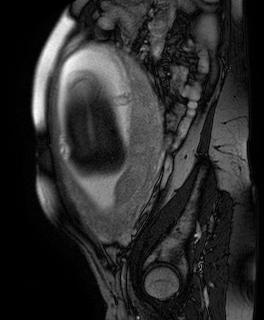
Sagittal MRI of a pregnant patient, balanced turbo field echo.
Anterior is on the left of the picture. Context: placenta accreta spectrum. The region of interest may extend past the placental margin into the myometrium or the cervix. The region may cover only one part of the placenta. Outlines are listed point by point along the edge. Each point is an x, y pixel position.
The placenta accreta region of interest is at most about 20% as thick as it is long. It fills about 7% of the picture.
Placenta accreta region of interest: outline 118,50 153,77 165,110 162,168 136,232 127,243 119,242 114,235 115,188 128,164 132,99 131,75.